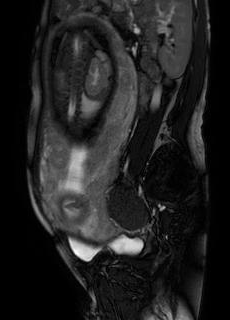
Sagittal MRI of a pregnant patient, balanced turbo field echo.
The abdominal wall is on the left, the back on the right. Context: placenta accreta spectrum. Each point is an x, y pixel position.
Maternal kidney: (174, 68).
Paraspinal muscle: (187, 97).
Iliopsoas muscle: (147, 127).
Placenta: (101, 170).
Maternal bladder: (124, 244) and (85, 252).